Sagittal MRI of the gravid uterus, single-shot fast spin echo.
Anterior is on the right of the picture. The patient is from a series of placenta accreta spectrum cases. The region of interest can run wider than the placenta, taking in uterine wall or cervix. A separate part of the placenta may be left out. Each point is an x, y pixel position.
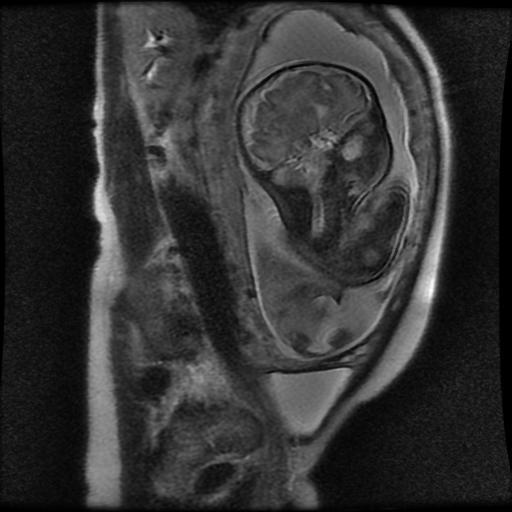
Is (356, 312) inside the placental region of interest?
No.
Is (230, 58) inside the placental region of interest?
Yes, it is inside.